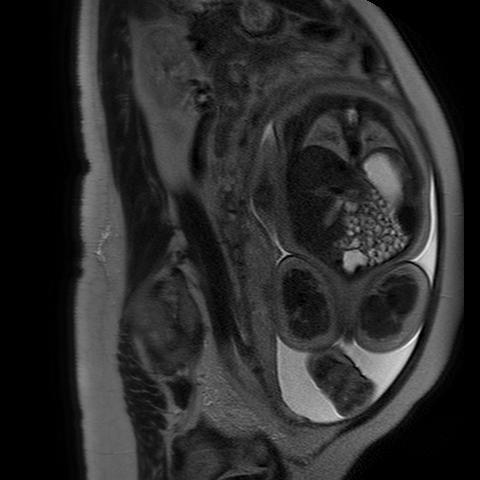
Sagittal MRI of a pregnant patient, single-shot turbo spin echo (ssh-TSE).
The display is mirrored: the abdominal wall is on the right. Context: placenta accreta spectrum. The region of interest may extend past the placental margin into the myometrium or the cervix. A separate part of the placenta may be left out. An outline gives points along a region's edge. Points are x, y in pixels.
From top to bottom the region of interest for placenta accreta covers roughly 45% of the picture. It is at most about 15% as thick as it is long.
{"region of interest for placenta accreta": "outline 239,208 240,253 252,347 265,390 282,415 274,376 273,333 265,289 272,260 256,223 246,209"}